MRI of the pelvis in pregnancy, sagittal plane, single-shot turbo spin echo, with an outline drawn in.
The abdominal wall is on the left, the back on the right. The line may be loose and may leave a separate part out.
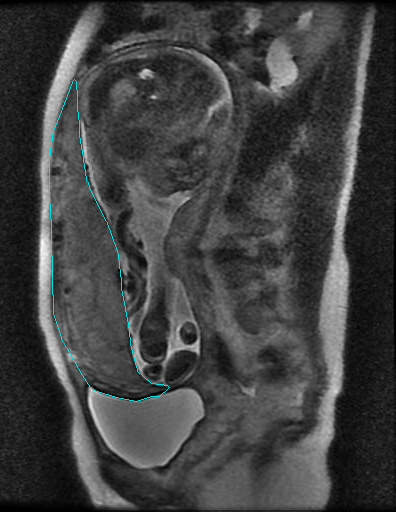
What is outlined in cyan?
The placental region of interest. At its thickest the region measures about 20% of its long extent. It fills about 7% of the picture.